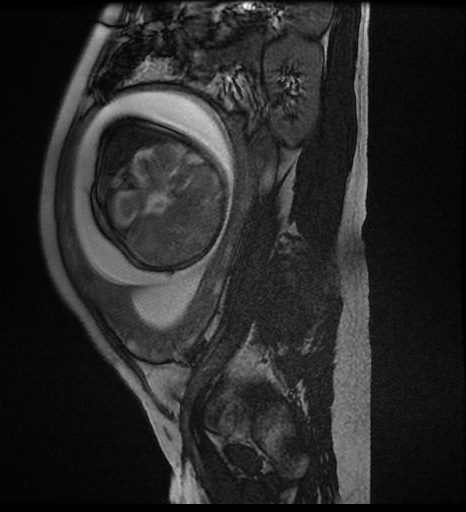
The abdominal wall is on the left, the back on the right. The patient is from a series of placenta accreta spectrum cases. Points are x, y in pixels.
Sagittal MRI of a pregnant patient, balanced turbo field echo.
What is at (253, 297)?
Iliopsoas muscle.
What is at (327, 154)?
Paraspinal muscle.
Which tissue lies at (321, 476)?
Gluteal muscle.
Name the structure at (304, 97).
Maternal kidney.
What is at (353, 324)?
Subcutaneous fat.